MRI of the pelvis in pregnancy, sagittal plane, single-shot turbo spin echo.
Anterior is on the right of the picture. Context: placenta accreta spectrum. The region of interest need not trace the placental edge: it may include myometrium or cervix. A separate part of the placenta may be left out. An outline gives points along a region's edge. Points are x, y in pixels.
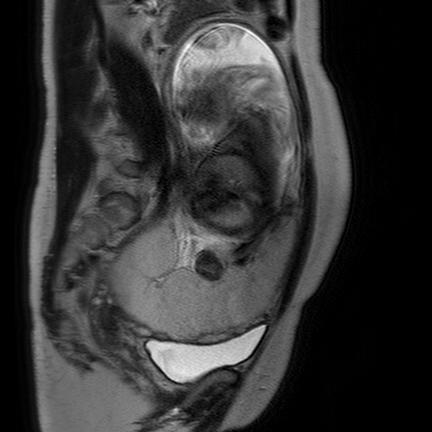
Position of the placenta accreta region of interest: outline 157,208 118,244 100,271 91,318 100,346 114,348 124,326 168,341 206,343 257,324 289,270 298,211 275,225 241,268 228,268 212,281 189,269 174,270 161,282 155,277 175,265 178,244 171,223 155,218.
The region takes up about 9% of the picture's area. It spans about 30% of the picture's height.